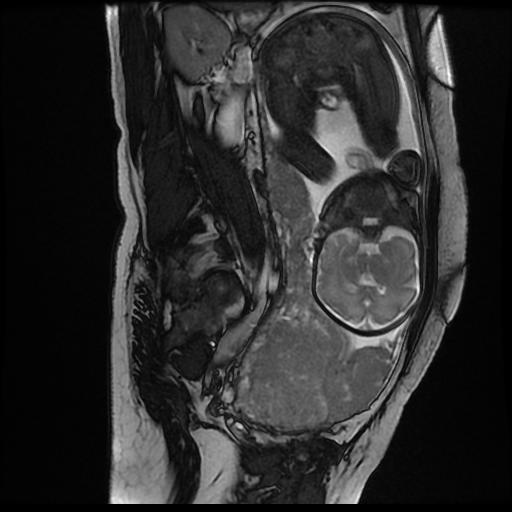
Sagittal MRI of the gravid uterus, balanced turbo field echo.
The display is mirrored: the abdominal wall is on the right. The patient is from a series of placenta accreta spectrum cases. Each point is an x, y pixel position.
Maternal kidney: (197, 45).
Fetal limb: (377, 95) and (284, 97).
Paraspinal muscle: (153, 114).
Iliopsoas muscle: (221, 201).
Rectum or sigmoid colon: (194, 358).
Placenta: (316, 364).